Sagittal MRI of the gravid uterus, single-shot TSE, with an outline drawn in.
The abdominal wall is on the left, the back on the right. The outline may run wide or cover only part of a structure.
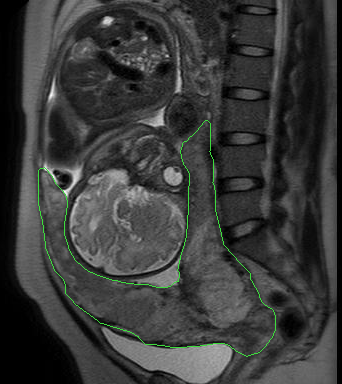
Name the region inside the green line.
The placental region of interest. It takes up about 14% of the picture's area.